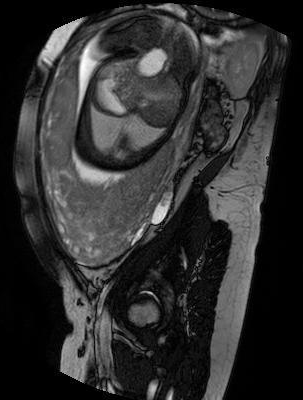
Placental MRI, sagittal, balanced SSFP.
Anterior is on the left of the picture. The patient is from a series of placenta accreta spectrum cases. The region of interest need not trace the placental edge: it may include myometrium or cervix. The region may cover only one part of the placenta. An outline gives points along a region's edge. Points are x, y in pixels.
From top to bottom the region of interest for placenta accreta covers roughly 55% of the picture.
Position of the region of interest for placenta accreta: outline (73, 53) (79, 59) (67, 142) (78, 178) (91, 185) (122, 181) (152, 162) (175, 137) (175, 166) (145, 231) (123, 255) (93, 266) (71, 256) (38, 166) (44, 100) (59, 61).